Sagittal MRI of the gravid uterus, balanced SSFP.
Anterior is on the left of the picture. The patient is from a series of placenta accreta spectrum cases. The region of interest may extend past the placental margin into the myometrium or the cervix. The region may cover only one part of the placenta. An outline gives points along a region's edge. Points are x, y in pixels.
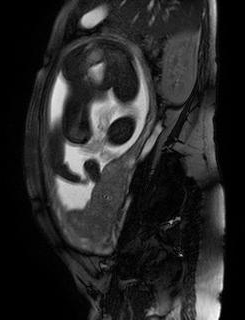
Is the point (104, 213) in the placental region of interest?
Yes, it is inside.
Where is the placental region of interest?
Placental region of interest: outline (136, 149) (139, 151) (127, 187) (123, 224) (111, 252) (96, 253) (74, 246) (63, 235) (55, 211) (82, 211) (109, 162).